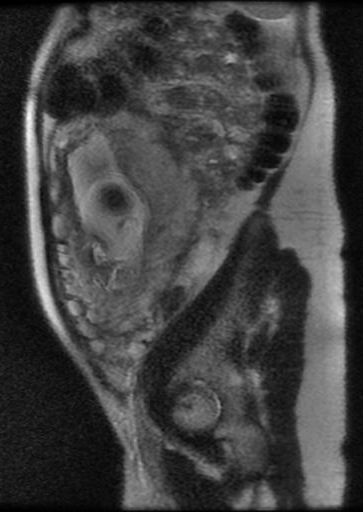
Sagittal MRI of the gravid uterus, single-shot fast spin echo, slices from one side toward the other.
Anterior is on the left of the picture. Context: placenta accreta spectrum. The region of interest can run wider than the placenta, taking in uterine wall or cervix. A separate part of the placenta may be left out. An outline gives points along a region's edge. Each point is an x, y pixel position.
Image 1: region of interest for placenta accreta, outline 116,114 134,114 164,129 198,198 195,226 175,267 155,303 139,314 148,201 106,133.
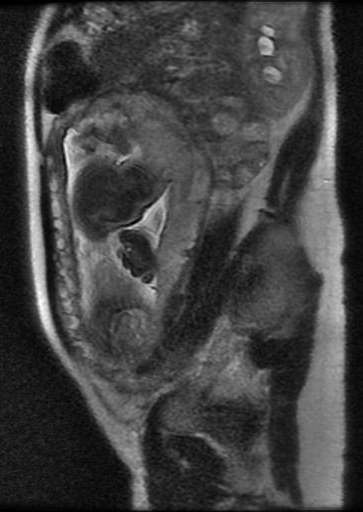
Image 2: region of interest, outline 109,90 147,91 178,104 212,177 184,274 167,300 157,305 157,262 170,204 170,181 141,153 120,109 79,117 94,98.
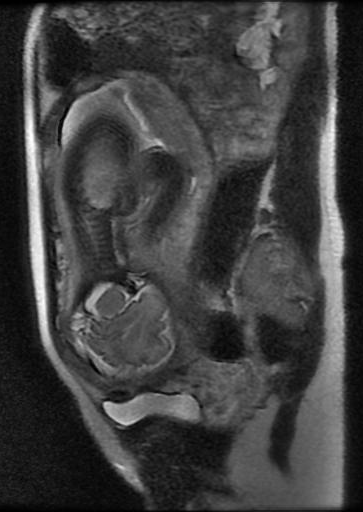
Image 3: region of interest, outline 141,72 150,73 175,90 193,113 211,154 212,181 191,259 195,353 193,361 180,365 181,334 177,306 162,276 162,269 164,247 195,195 196,171 173,154 129,98 129,82.
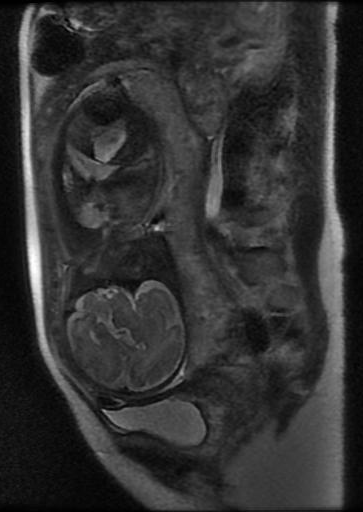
Image 4: region of interest, outline 147,71 173,83 182,113 206,144 199,231 209,264 235,310 235,325 218,363 245,365 255,372 263,394 254,414 229,431 220,408 184,392 188,319 167,230 173,170 157,119 131,97 126,82 127,72.
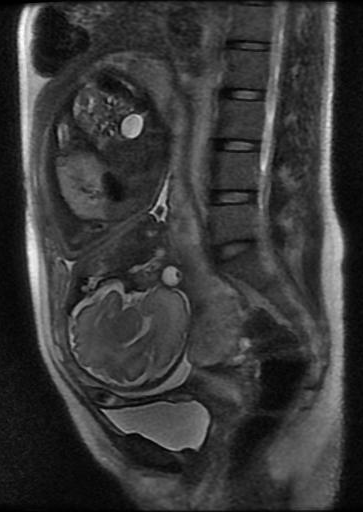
Image 5: region of interest, outline 122,50 155,53 169,63 171,81 186,102 190,137 184,179 197,210 201,244 242,303 243,320 234,356 219,368 251,386 250,405 244,417 235,421 228,422 199,396 184,391 192,365 188,353 196,308 186,271 172,255 168,236 173,174 170,123 151,91 135,77 108,69 88,76 106,53.
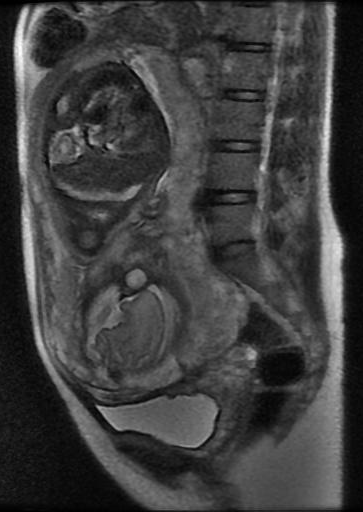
Image 6: region of interest, outline 144,49 174,59 200,114 195,207 211,259 240,288 246,303 242,323 225,354 188,375 179,362 180,348 193,333 197,306 189,281 162,233 164,189 175,157 176,131.
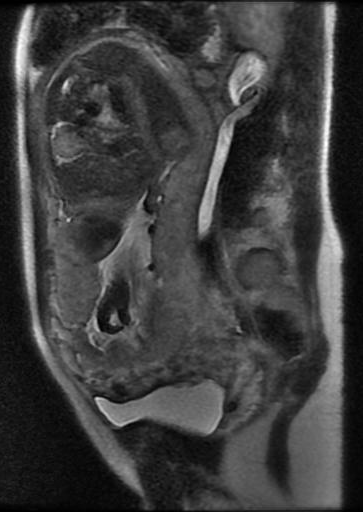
Image 7: region of interest, outline 154,47 183,65 206,103 214,142 198,206 195,261 202,280 230,308 232,328 225,353 209,371 119,402 79,379 58,347 47,317 42,240 59,209 69,261 95,269 97,291 85,325 97,353 116,342 136,351 151,343 156,219 171,175 194,152 192,120 155,61.
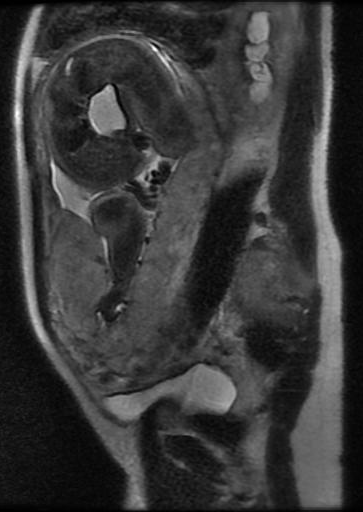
Image 8: region of interest, outline 182,58 206,96 222,153 197,232 170,359 152,380 111,388 94,381 59,337 46,312 36,262 57,219 64,212 78,217 95,237 104,268 102,290 94,304 96,323 105,334 119,328 128,313 171,180 183,159 199,151 195,111 180,78.
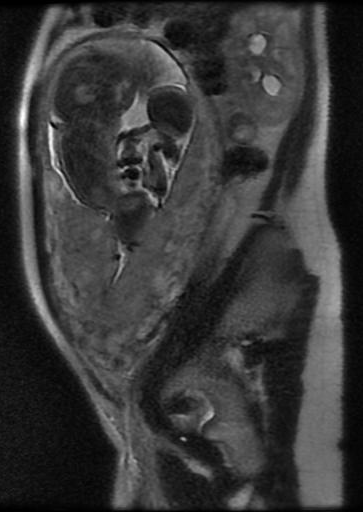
Image 9: region of interest, outline 191,86 204,96 219,131 220,179 206,228 156,343 131,368 108,369 76,346 57,311 43,254 41,175 47,170 70,202 107,221 116,261 112,285 145,239 191,146.
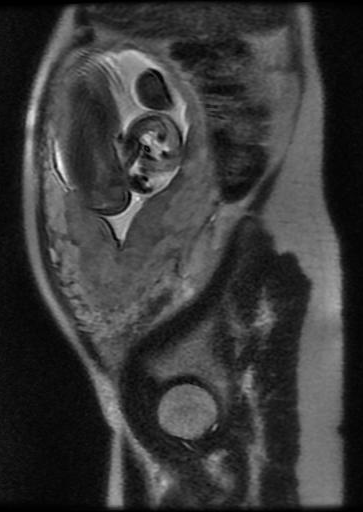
Image 10: region of interest, outline 198,102 217,200 139,337 101,344 76,320 55,282 43,239 39,181 47,165 86,212 106,222 120,250 142,207 180,175 193,126 190,105.